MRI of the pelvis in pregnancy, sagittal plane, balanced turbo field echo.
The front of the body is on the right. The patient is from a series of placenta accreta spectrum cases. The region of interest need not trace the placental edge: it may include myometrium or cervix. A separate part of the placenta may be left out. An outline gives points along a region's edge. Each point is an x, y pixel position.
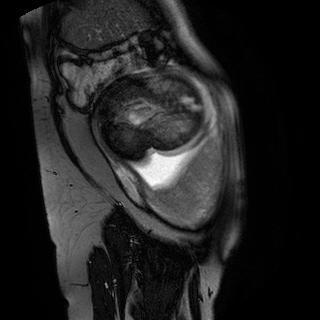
Placental region of interest: outline 217,135 197,154 174,188 152,192 146,184 142,189 148,205 162,221 188,229 201,226 214,207 223,158 223,139.
The region fills about 4% of the picture. From top to bottom the region covers roughly 30% of the picture.